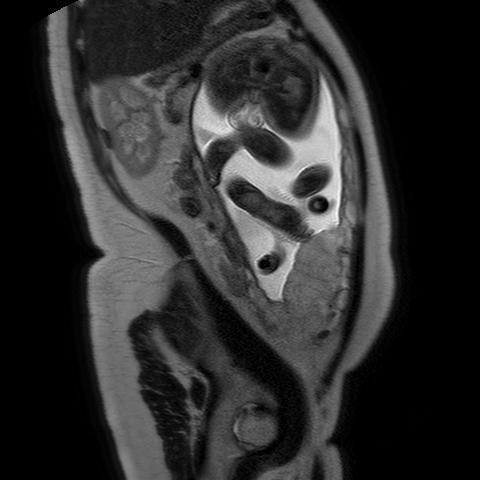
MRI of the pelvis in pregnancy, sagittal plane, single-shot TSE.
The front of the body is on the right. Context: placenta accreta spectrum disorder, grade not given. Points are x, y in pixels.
Fetal trunk: (230, 86) and (288, 114).
Maternal bowel: (212, 258).
Subcutaneous fat: (139, 262).
Placenta: (324, 284).
Hip bone: (216, 357).
Gluteal muscle: (166, 397).
Iliopsoas muscle: (289, 411).